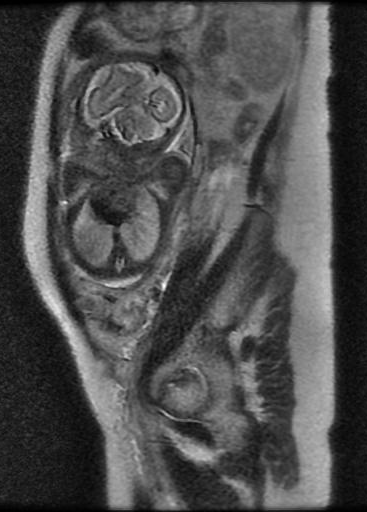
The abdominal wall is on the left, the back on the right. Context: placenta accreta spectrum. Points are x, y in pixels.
Placental MRI, sagittal, single-shot turbo spin echo.
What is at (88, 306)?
Placenta.
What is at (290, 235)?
Subcutaneous fat.
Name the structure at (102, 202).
Fetal trunk.
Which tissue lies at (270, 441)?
Gluteal muscle.